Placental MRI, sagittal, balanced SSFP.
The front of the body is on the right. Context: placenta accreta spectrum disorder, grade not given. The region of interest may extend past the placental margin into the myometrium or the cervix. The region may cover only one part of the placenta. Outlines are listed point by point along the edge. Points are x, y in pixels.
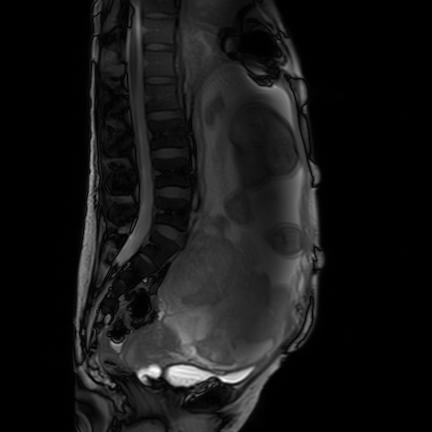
- The placental region of interest fills about 9% of the picture.
Placental region of interest: outline 206,214 196,217 188,243 160,287 159,317 125,343 123,353 139,374 157,377 169,364 193,364 218,374 253,365 273,352 304,315 308,296 273,286 268,275 253,272 258,257 248,232 233,246 225,238 226,219.